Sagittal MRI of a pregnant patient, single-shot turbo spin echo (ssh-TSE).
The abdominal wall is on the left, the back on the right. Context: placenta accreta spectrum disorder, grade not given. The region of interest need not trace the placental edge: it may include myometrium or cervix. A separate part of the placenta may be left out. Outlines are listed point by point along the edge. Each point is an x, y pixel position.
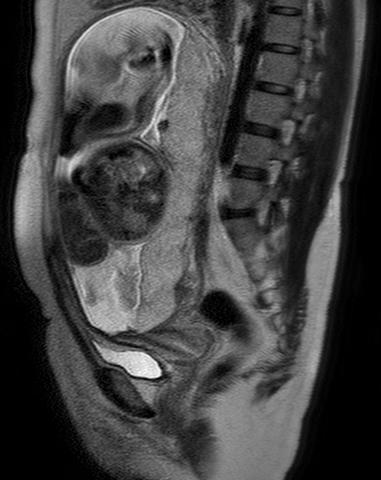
Measurements: The placental region of interest spans about 70% of the picture's height. At its thickest the region measures about 15% of its long extent.
Position of the placental region of interest: outline 194,21 221,47 229,83 205,205 198,302 184,318 219,335 210,356 185,365 135,347 132,338 142,310 144,251 175,202 163,127.